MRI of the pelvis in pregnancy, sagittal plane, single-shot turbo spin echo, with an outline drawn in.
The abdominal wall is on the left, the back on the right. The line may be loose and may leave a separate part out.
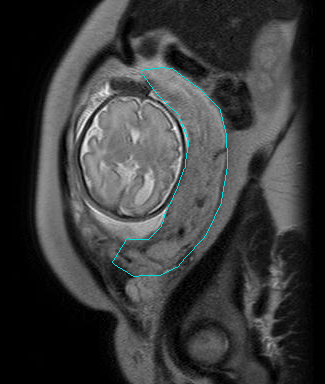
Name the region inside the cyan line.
The placental region of interest. It spans about 55% of the picture's height.